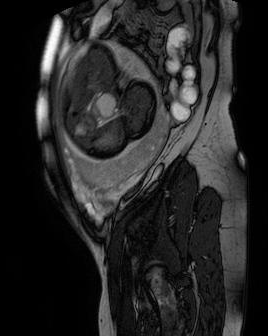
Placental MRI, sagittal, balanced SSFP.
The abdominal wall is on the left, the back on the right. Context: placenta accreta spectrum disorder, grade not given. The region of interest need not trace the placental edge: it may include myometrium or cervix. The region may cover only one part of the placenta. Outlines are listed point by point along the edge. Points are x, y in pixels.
From top to bottom the placental region of interest covers roughly 40% of the picture.
Position of the placental region of interest: outline 161,99 167,114 167,134 156,158 134,193 123,198 99,225 74,196 62,144 88,162 125,156 152,128.